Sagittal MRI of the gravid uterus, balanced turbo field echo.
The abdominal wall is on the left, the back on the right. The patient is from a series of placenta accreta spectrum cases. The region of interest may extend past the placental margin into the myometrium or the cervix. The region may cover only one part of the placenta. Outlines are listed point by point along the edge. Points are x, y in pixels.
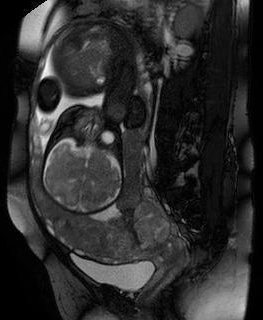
The placental region of interest spans about 45% of the picture's height.
Placental region of interest: outline (141, 129) (148, 129) (143, 153) (147, 178) (171, 224) (170, 233) (183, 240) (190, 254) (186, 266) (177, 273) (147, 259) (105, 264) (81, 256) (48, 228) (33, 204) (29, 166) (30, 156) (36, 151) (42, 192) (55, 206) (102, 224) (117, 219) (121, 213) (117, 203) (126, 175) (125, 133).